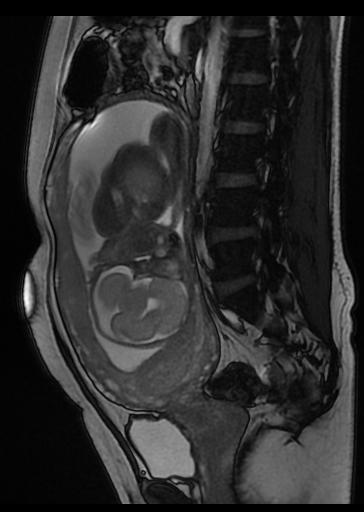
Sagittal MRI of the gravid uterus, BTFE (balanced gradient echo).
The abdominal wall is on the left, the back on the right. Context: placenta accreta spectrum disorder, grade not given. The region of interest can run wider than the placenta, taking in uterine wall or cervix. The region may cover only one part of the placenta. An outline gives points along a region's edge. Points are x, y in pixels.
- The placenta accreta region of interest fills about 8% of the picture.
Position of the placenta accreta region of interest: outline 64,156 65,216 86,286 86,311 94,338 116,370 138,372 182,332 198,282 217,339 204,394 243,413 226,450 193,445 172,418 153,409 130,409 102,396 82,367 55,299 54,229 44,201 48,171.